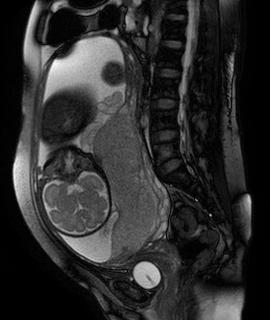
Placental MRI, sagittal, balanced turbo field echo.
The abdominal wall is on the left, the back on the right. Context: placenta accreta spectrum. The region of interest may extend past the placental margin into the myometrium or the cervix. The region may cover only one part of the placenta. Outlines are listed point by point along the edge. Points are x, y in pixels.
Measurements: From top to bottom the region of interest for placenta accreta covers roughly 50% of the picture. At its thickest the region measures about 30% of its long extent.
Position of the region of interest for placenta accreta: outline 130,107 135,109 153,170 169,200 165,238 175,245 179,255 175,272 148,261 102,263 110,257 113,226 121,212 107,170 93,148 98,131 119,111.